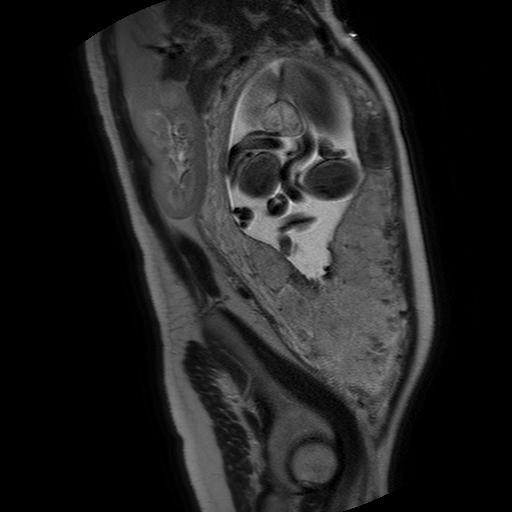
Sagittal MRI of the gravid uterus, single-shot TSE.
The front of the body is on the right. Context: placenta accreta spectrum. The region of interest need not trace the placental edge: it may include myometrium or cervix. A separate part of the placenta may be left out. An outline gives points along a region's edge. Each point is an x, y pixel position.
From top to bottom the placental region of interest covers roughly 45% of the picture. It fills about 8% of the picture.
Placental region of interest: outline (382, 170) (364, 179) (339, 223) (335, 271) (324, 283) (299, 277) (277, 251) (245, 238) (285, 341) (305, 367) (357, 405) (378, 406) (392, 385) (408, 311) (391, 178).